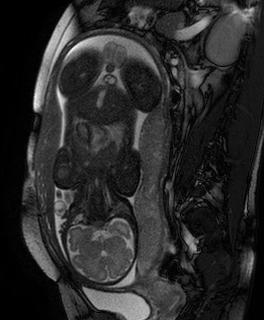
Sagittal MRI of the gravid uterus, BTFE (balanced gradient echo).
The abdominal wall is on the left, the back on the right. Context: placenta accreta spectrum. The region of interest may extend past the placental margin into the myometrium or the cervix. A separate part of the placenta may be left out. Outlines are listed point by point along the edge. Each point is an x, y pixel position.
- The placental region of interest is at most about 15% as thick as it is long.
- From top to bottom the region covers roughly 65% of the picture.
Placental region of interest: outline (165, 101) (170, 115) (166, 177) (161, 189) (166, 234) (154, 275) (158, 281) (169, 283) (183, 292) (181, 305) (168, 313) (137, 292) (133, 285) (139, 252) (139, 222) (135, 200) (144, 175) (139, 148) (140, 134) (145, 120).